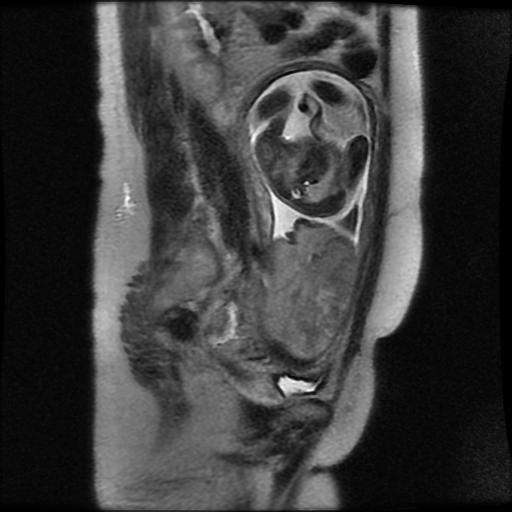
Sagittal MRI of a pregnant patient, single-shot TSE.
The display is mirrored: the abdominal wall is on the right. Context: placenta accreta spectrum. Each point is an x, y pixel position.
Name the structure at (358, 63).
Maternal bowel.
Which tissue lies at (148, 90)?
Paraspinal muscle.
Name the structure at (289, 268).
Placenta.
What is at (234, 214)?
Iliopsoas muscle.
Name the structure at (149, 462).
Gluteal muscle.